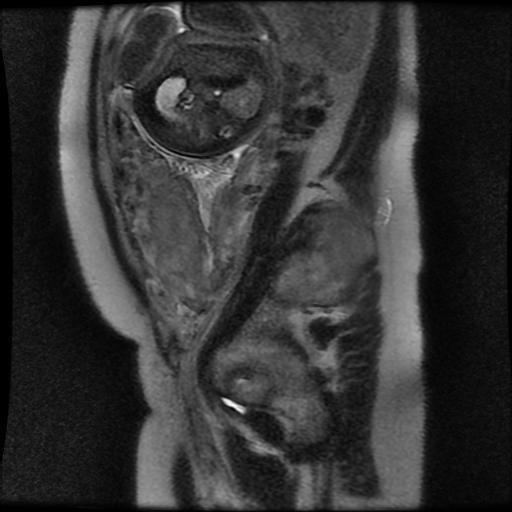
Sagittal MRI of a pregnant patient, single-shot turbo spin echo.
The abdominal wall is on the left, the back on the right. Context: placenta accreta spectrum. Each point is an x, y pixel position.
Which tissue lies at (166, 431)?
Subcutaneous fat.
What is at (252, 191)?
Myometrium.
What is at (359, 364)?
Gluteal muscle.
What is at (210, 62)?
Fetal trunk.
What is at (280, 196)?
Iliopsoas muscle.